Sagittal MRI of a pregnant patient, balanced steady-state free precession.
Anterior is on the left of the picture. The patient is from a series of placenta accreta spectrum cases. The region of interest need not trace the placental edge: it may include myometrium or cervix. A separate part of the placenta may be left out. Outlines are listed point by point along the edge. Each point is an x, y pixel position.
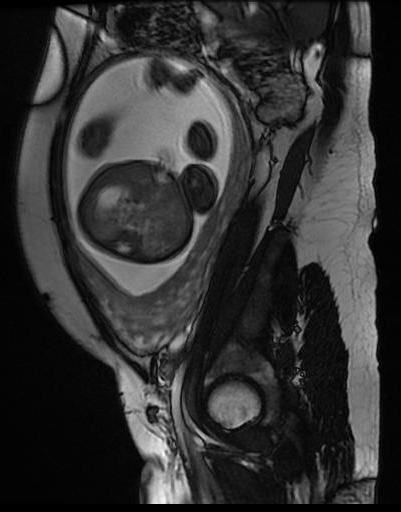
Placenta accreta region of interest: outline 238,110 250,131 246,186 235,212 221,227 213,247 206,289 196,308 170,341 142,355 124,342 97,296 82,283 71,244 74,241 112,284 125,293 142,295 161,284 189,255 222,192 230,170.
The region takes up about 5% of the picture's area.